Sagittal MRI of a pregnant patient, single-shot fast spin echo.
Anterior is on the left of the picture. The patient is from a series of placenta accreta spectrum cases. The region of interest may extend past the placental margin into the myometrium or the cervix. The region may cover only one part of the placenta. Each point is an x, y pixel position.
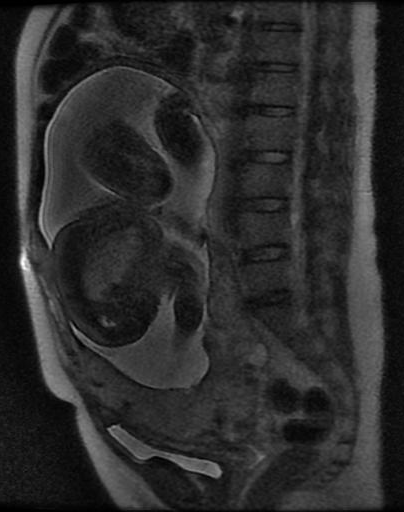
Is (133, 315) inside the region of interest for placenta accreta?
No, it is outside.
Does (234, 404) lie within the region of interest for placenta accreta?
Yes, it is inside.
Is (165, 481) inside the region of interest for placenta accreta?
No, it is outside.